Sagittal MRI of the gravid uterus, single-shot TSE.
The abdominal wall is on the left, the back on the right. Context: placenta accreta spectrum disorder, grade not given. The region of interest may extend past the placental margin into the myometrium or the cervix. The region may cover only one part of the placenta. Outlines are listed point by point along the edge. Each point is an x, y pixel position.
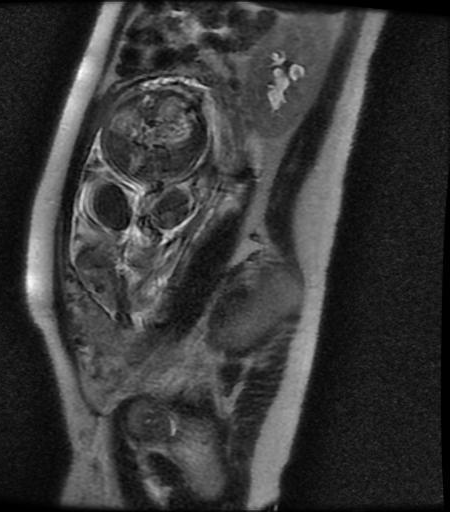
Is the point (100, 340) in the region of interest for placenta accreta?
Yes, it lies within the region.
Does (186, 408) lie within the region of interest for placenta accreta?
No, it is outside.
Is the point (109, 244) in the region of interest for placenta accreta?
No, it is outside.
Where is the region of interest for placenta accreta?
Region of interest for placenta accreta: outline 69,269 130,340 134,364 118,379 100,378 81,361 64,298.